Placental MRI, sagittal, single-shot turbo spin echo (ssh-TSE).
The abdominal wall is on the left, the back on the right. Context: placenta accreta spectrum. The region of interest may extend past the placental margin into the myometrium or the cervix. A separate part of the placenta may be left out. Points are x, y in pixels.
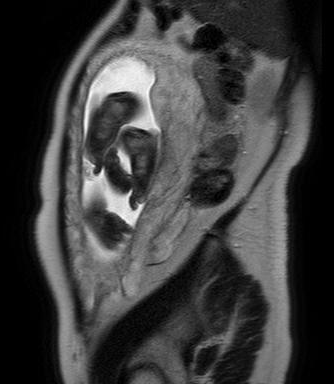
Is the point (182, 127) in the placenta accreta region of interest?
Yes, it lies within the region.
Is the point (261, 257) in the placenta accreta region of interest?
No, it is outside.